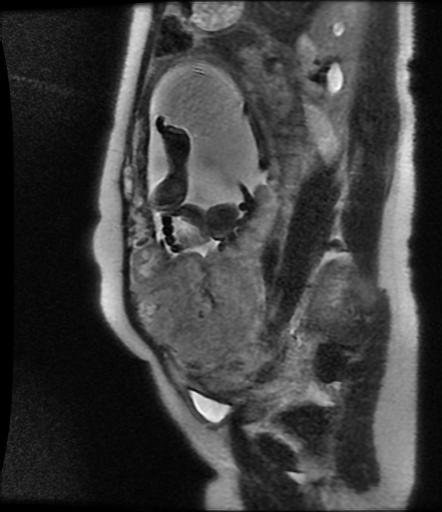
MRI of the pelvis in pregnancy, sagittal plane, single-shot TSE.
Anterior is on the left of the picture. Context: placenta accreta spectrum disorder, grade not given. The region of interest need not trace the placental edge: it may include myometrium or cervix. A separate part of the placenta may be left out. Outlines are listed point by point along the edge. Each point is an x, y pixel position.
Position of the region of interest for placenta accreta: outline (270, 183) (278, 186) (278, 209) (261, 265) (268, 345) (243, 390) (209, 390) (167, 357) (138, 320) (131, 266) (146, 242) (168, 257) (200, 259) (233, 245) (260, 188).
- The region fills about 8% of the picture.